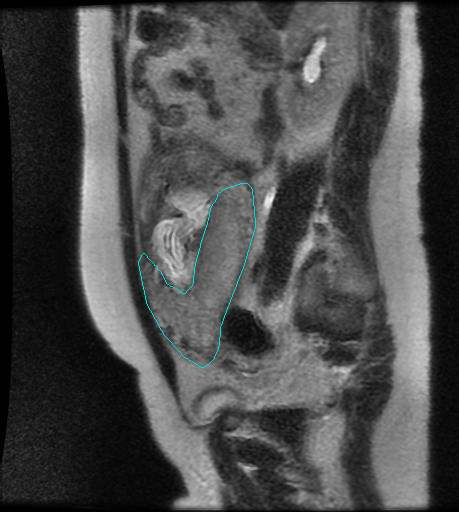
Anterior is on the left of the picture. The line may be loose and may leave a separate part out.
Sagittal MRI of the gravid uterus, single-shot TSE, with an outline drawn in.
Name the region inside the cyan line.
The placental region of interest. It fills about 4% of the picture. From top to bottom the region covers roughly 35% of the picture.